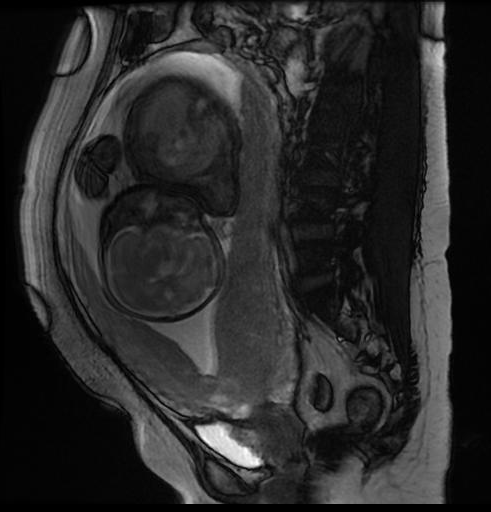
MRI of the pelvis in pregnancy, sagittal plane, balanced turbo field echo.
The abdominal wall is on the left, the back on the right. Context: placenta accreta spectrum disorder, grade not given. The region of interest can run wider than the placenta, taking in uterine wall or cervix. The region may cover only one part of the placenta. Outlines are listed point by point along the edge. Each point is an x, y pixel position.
Position of the placenta accreta region of interest: outline (253, 64) (280, 96) (276, 249) (297, 333) (298, 419) (305, 427) (300, 458) (278, 463) (247, 452) (221, 423) (181, 415) (154, 394) (99, 331) (75, 293) (72, 271) (73, 241) (114, 310) (152, 324) (191, 370) (216, 375) (214, 317) (243, 197) (245, 82).
From top to bottom the region covers roughly 80% of the picture.